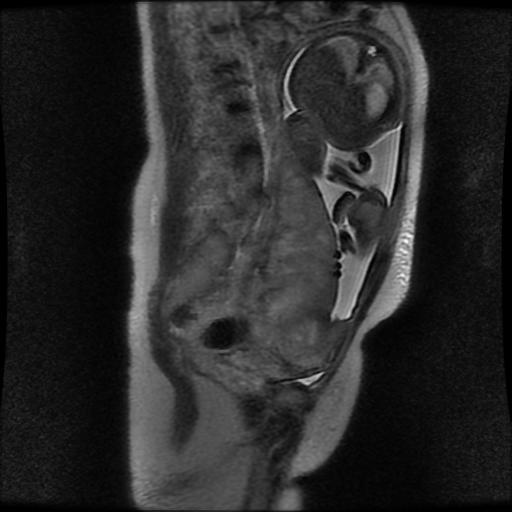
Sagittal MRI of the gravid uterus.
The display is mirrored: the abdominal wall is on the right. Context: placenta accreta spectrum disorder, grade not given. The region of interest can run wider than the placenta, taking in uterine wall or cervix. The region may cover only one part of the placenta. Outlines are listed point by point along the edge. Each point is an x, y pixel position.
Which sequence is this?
Single-shot turbo spin echo.
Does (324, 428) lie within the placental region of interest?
No.
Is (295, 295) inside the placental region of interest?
Yes, it lies within the region.
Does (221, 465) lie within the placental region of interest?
No, it is outside.
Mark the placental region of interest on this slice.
Placental region of interest: outline 276,141 270,144 273,183 238,312 249,321 257,347 279,365 314,368 336,355 353,318 336,324 328,318 337,281 336,239 313,181.